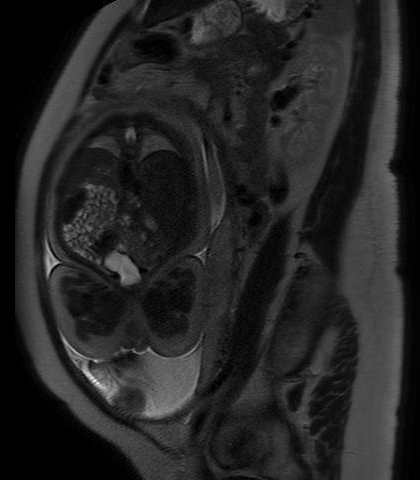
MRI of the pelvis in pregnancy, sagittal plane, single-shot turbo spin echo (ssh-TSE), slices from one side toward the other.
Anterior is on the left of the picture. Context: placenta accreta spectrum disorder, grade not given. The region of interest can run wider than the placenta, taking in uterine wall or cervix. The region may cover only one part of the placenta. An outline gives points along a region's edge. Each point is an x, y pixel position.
Image 1: placental region of interest, outline 232,208 235,250 222,349 209,380 199,389 211,298 208,266 211,248 219,227.
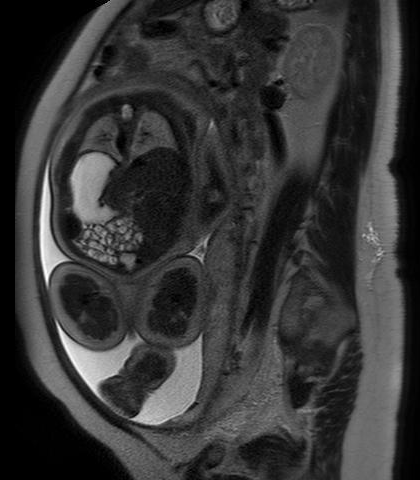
Image 2: region of interest, outline 233,212 239,215 239,250 235,301 224,360 210,403 197,420 183,429 168,428 165,427 197,403 203,384 205,331 213,305 213,272 206,256 216,230.
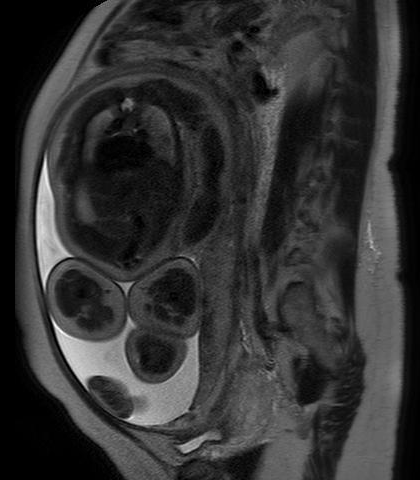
Image 3: region of interest, outline 236,213 239,226 235,284 239,365 220,405 205,427 181,433 156,431 173,423 196,401 206,309 203,260.
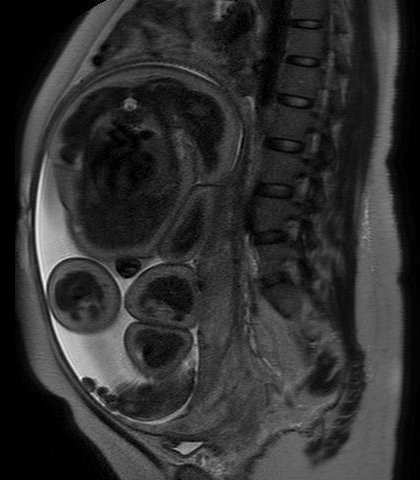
Image 4: region of interest, outline 243,173 235,288 239,338 261,369 263,410 253,438 218,446 208,436 168,434 190,409 199,383 205,317 201,260 217,239 229,183.
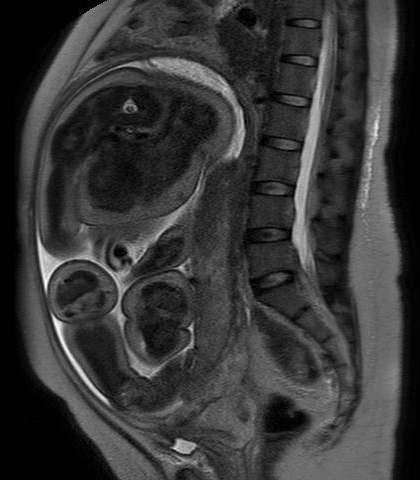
Image 5: region of interest, outline 243,161 250,161 239,243 247,340 243,384 255,402 256,427 247,445 220,447 176,431 176,413 196,364 200,295 193,220 213,171.
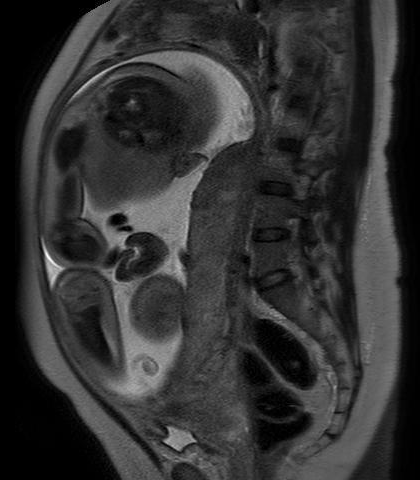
Image 6: region of interest, outline 245,143 263,146 242,237 237,297 235,351 247,431 240,442 213,441 165,422 152,410 181,357 187,326 190,208 212,160.
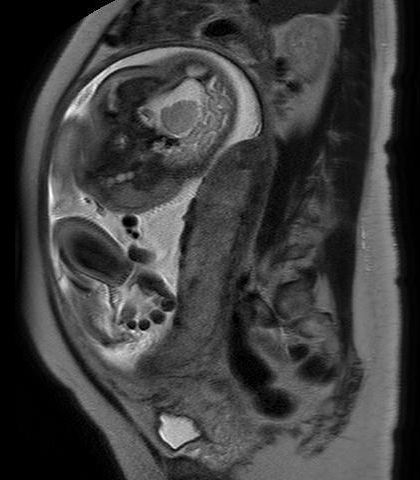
Image 7: region of interest, outline 259,135 271,155 208,370 146,371 153,352 179,325 185,255 207,174 222,154.
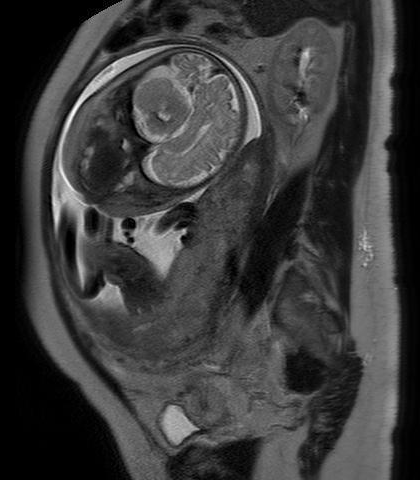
Image 8: region of interest, outline 253,140 272,141 271,176 217,347 184,368 148,375 119,363 99,343 91,310 139,315 162,307 173,292 172,270 202,220 199,202.
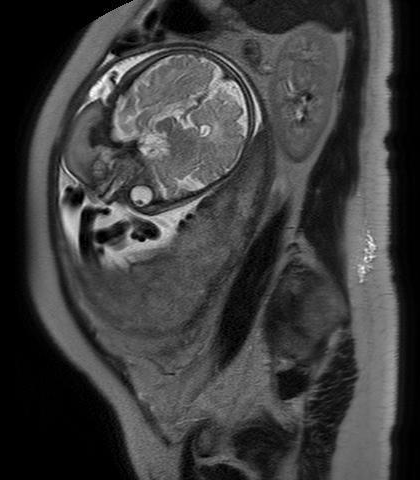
Image 9: region of interest, outline 265,129 272,133 270,174 209,327 191,346 165,354 129,351 98,334 76,304 68,270 109,272 167,251 247,166.
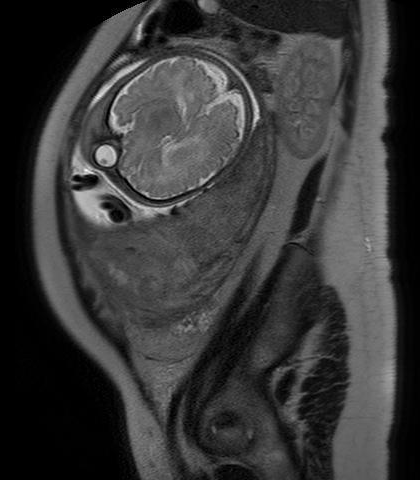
Image 10: region of interest, outline 270,116 271,180 235,263 200,303 163,323 136,325 108,304 87,271 79,221 99,230 178,212 227,177.
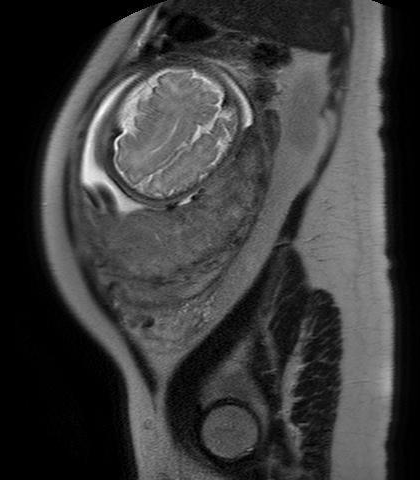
Image 11: region of interest, outline 258,116 267,141 267,187 227,269 193,296 163,305 136,302 99,278 84,240 78,195 114,219 178,208 237,157.
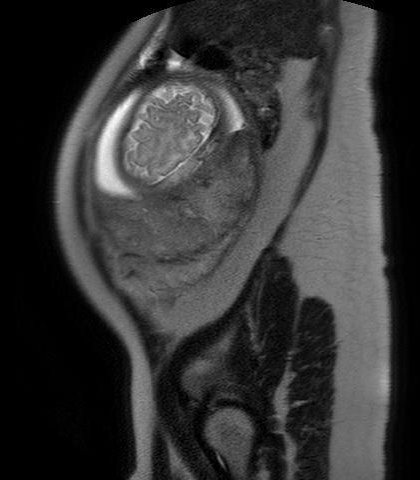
Image 12: region of interest, outline 251,129 254,198 214,268 186,289 159,295 122,274 100,240 95,189 131,202 175,196 216,167 234,133.